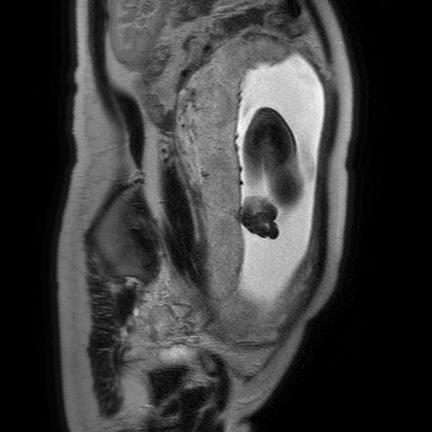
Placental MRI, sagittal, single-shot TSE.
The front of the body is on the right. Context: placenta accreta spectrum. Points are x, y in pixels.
Position of the amniotic fluid: (293, 88) and (261, 253).
Position of the placenta: (213, 187).
Position of the iliopsoas muscle: (179, 239).
Position of the gluteal muscle: (110, 312).